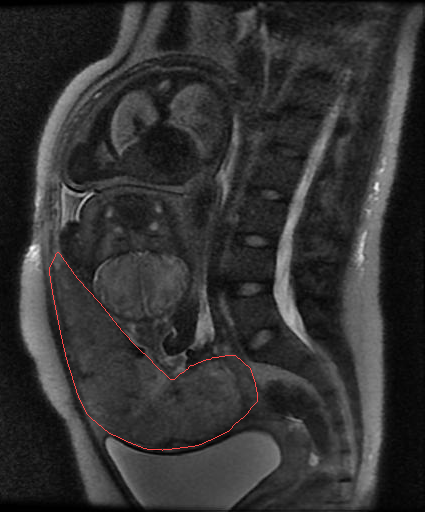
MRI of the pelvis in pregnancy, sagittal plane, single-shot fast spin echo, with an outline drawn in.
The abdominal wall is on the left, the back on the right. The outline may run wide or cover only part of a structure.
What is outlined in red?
The placenta accreta region of interest. From top to bottom the region covers roughly 40% of the picture.